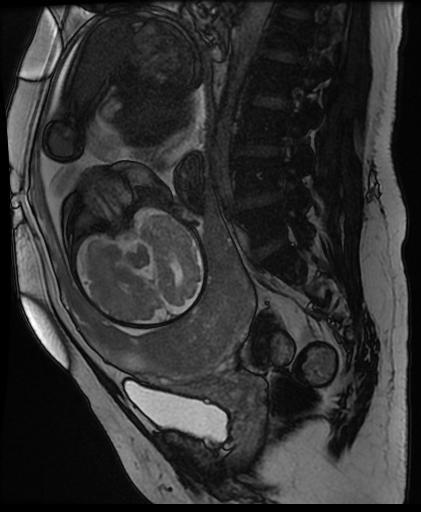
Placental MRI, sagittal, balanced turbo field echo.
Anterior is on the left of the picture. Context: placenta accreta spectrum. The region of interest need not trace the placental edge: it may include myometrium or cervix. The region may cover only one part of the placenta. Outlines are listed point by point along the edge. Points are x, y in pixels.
Measurements: From top to bottom the placental region of interest covers roughly 50% of the picture. It fills about 8% of the picture.
Position of the placental region of interest: outline (31, 158) (48, 222) (80, 293) (101, 320) (135, 338) (176, 325) (200, 303) (209, 282) (209, 187) (254, 293) (241, 352) (244, 367) (265, 380) (266, 399) (256, 419) (240, 422) (201, 398) (156, 388) (110, 362) (85, 340) (67, 309) (38, 225).